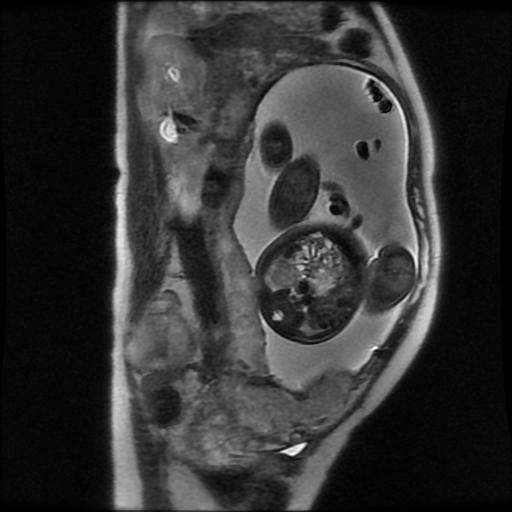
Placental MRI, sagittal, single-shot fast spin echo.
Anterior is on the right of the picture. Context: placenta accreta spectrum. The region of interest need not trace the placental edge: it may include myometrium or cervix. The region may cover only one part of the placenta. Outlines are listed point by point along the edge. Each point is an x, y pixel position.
- The placenta accreta region of interest spans about 65% of the picture's height.
- It takes up about 6% of the picture's area.
Placenta accreta region of interest: outline 252,123 230,170 217,231 229,348 185,432 185,438 206,461 230,463 304,441 338,419 354,401 356,377 350,366 335,367 296,393 282,389 269,374 254,282 231,229.